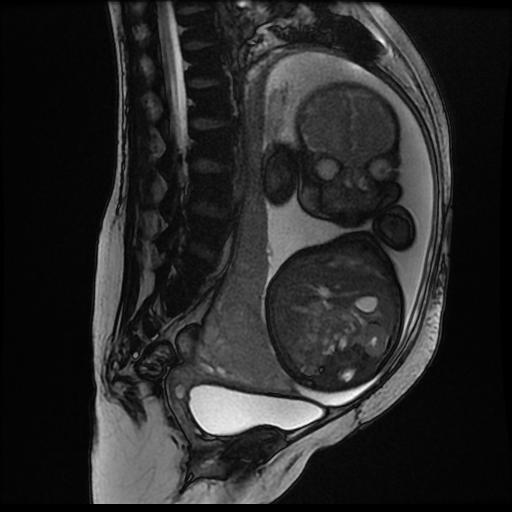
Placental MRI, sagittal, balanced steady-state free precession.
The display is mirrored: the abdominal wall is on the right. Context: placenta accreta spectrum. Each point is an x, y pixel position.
{"maternal bowel": "(354, 40)", "amniotic fluid": "(310, 68)", "fetal brain": "(323, 113)", "maternal vertebral body": "(216, 145)", "fetal trunk": "(316, 268) and (356, 327)", "placenta": "(252, 288)", "maternal bladder": "(220, 414) and (294, 415)"}